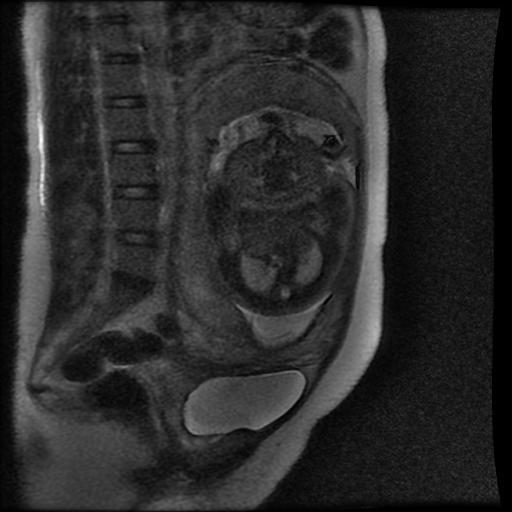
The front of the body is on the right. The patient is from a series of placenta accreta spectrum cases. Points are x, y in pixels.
Sagittal MRI of the gravid uterus, single-shot turbo spin echo.
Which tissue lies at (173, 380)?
Cervix.
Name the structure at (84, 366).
Rectum or sigmoid colon.
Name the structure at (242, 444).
Pubic bone.
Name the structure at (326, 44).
Maternal bowel.
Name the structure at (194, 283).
Placenta.